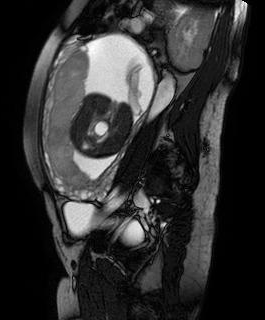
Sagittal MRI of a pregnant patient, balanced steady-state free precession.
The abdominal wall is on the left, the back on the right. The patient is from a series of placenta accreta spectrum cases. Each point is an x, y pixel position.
{"maternal kidney": "(207, 23)", "paraspinal muscle": "(211, 58)", "placenta": "(79, 64) and (57, 135)", "umbilical cord": "(131, 77)", "iliopsoas muscle": "(128, 175)", "gluteal muscle": "(173, 254) and (151, 277)"}